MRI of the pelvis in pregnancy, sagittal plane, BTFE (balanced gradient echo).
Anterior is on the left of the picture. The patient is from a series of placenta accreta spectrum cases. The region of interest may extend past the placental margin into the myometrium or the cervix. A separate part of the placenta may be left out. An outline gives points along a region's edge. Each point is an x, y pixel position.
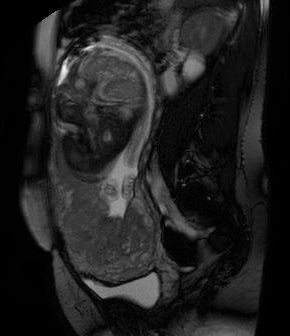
Placenta accreta region of interest: outline 56,133 69,176 95,187 104,202 105,215 126,214 141,173 158,210 161,240 149,274 99,286 74,267 55,221 51,155.
The region takes up about 9% of the picture's area.